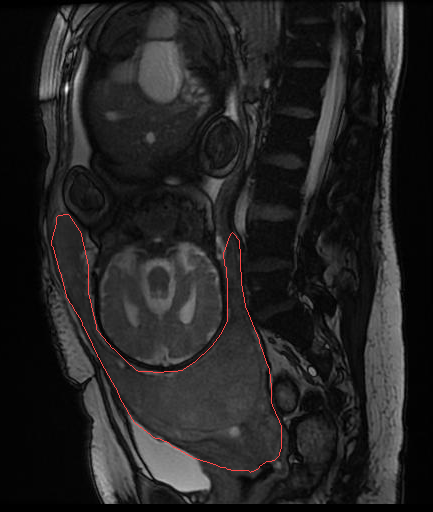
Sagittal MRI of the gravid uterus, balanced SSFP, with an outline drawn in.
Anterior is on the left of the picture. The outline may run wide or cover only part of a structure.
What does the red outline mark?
The placental region of interest. It spans about 50% of the picture's height. It fills about 8% of the picture.